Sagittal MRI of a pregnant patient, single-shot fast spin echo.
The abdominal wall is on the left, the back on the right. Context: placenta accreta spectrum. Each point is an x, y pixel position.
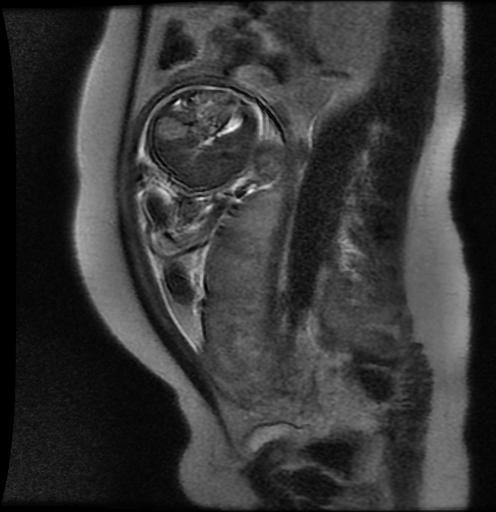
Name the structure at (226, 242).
Placenta.
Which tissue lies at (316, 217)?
Iliopsoas muscle.
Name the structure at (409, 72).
Paraspinal muscle.
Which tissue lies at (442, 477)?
Subcutaneous fat.